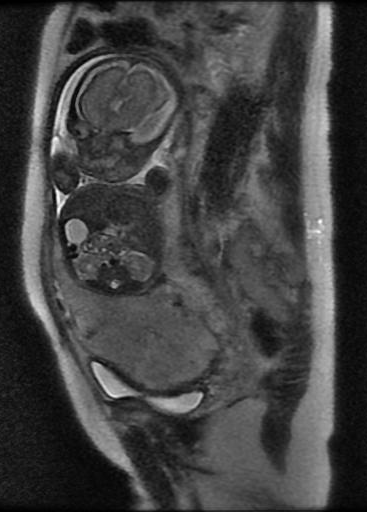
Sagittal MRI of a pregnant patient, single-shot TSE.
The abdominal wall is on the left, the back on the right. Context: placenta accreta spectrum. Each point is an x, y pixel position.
Position of the iliopsoas muscle: (238, 117) and (216, 180).
Position of the paraspinal muscle: (285, 171).
Position of the fetal trunk: (87, 204) and (141, 265).
Position of the hip bone: (274, 265).
Position of the placenta: (128, 354).
Position of the gluteal muscle: (284, 389).